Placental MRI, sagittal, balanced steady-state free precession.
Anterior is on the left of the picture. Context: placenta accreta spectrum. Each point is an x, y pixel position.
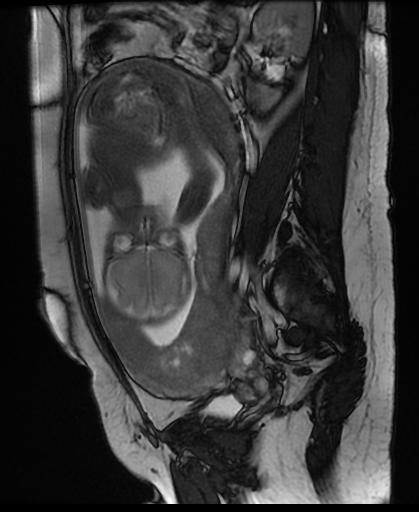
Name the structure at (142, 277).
Fetal brain.
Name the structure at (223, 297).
Placenta.
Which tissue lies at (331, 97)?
Paraspinal muscle.
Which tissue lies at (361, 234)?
Subcutaneous fat.
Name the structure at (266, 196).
Iliopsoas muscle.